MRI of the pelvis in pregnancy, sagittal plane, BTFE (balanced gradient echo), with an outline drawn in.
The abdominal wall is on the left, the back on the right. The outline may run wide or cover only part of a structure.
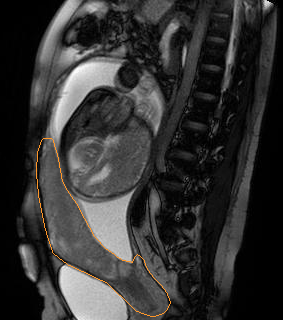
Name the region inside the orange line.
The region of interest for placenta accreta. At its thickest the region measures about 20% of its long extent.